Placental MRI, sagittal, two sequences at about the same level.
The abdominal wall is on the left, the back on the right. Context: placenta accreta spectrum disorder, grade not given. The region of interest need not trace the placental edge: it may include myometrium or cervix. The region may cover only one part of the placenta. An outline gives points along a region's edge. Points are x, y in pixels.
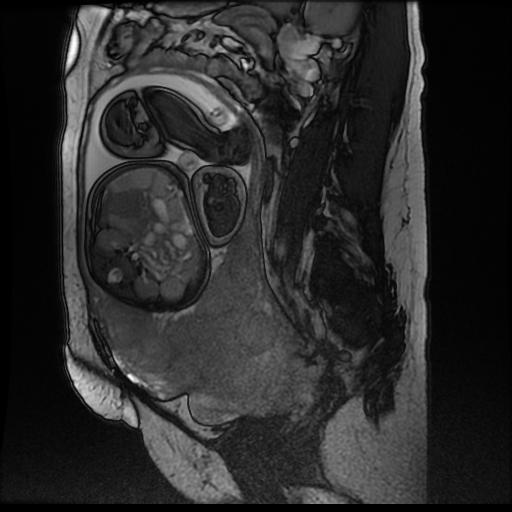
Image 1, BTFE (balanced gradient echo): region of interest for placenta accreta, outline 260,204 268,288 320,357 322,372 295,415 241,413 203,425 193,419 187,394 162,399 124,372 92,305 109,299 156,320 191,308.
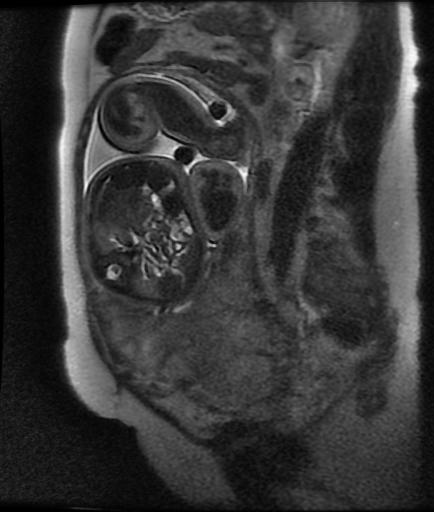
Image 2, single-shot fast spin echo: region of interest, outline 251,201 260,276 308,346 300,392 265,414 221,414 185,387 165,396 136,391 99,328 91,285 160,317 192,308 217,245.